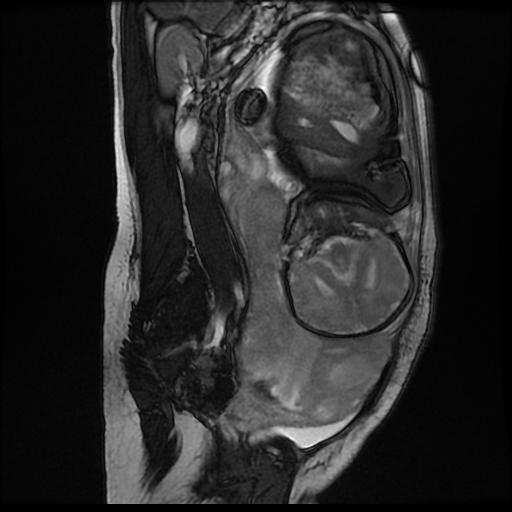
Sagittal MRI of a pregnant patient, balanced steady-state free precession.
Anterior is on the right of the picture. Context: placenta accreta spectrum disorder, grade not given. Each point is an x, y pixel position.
Position of the amniotic fluid: (264, 69).
Position of the fetal trunk: (330, 77).
Position of the maternal kidney: (170, 77).
Position of the iliopsoas muscle: (216, 259).
Position of the fetal brain: (356, 309).
Position of the gluteal muscle: (153, 391).
Position of the placenta: (289, 394) and (342, 395).
Position of the subcutaneous fat: (128, 453).